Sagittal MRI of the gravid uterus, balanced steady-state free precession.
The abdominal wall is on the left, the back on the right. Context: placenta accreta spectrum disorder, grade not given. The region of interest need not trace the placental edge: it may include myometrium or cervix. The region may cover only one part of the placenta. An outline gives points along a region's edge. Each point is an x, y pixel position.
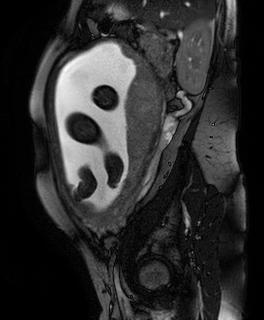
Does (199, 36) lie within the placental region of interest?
No.
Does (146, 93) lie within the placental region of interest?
Yes, it is inside.
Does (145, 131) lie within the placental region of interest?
Yes, it lies within the region.
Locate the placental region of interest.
Placental region of interest: outline 124,41 133,49 140,50 155,66 163,89 166,110 174,115 177,122 147,194 135,203 120,231 109,231 102,236 81,219 106,210 115,203 129,178 127,103 130,84 137,74 138,66 135,59 124,51.